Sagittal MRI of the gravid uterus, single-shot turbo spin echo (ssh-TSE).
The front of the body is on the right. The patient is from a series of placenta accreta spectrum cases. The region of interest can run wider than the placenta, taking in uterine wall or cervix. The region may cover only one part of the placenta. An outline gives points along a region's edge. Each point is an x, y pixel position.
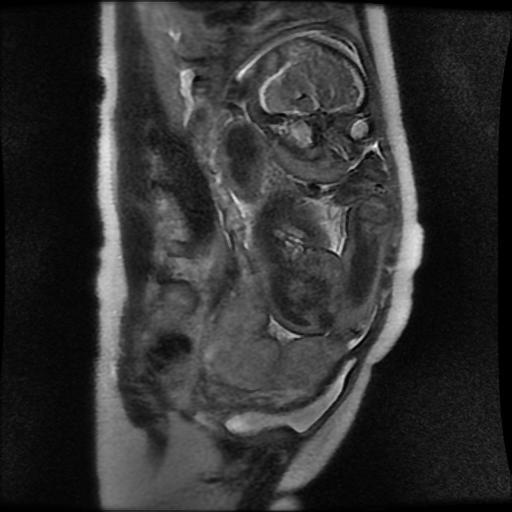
Position of the region of interest for placenta accreta: outline 235,248 199,345 203,395 235,408 280,409 305,402 328,386 344,362 345,347 313,337 281,349 272,339 260,337 269,321 248,255.
The region fills about 5% of the picture.